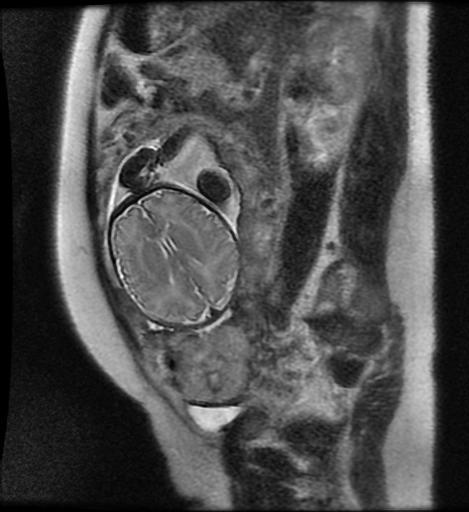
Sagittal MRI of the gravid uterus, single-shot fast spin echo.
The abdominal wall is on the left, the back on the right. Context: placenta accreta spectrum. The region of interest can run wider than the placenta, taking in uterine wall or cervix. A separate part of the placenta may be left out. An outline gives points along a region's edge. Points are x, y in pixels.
Placental region of interest: outline 218,115 249,122 272,146 282,188 282,228 268,296 266,345 243,399 211,401 176,392 120,296 161,333 185,330 206,335 231,314 241,275 241,190 209,137.
- The region is at most about 25% as thick as it is long.
- It fills about 7% of the picture.